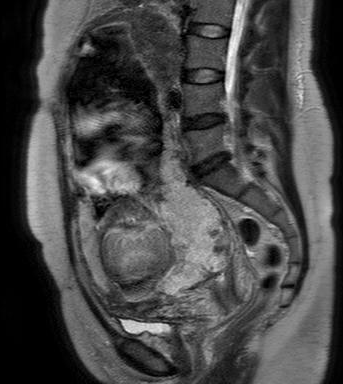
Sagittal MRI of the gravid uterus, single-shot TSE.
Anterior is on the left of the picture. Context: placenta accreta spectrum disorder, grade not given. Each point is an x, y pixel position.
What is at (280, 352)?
Subcutaneous fat.
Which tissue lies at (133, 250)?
Fetal brain.
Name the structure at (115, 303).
Myometrium.
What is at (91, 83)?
Fetal trunk.